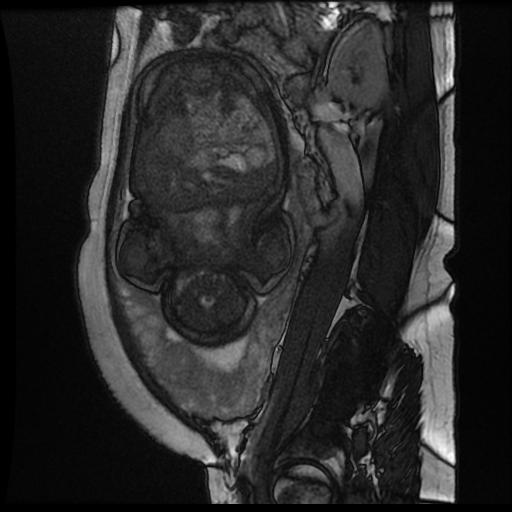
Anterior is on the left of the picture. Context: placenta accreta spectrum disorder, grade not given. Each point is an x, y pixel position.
Sagittal MRI of the gravid uterus, balanced steady-state free precession.
Position of the paraspinal muscle: (406, 157) and (397, 223).
Position of the maternal kidney: (344, 162).
Position of the iliopsoas muscle: (318, 302).
Position of the placenta: (191, 375).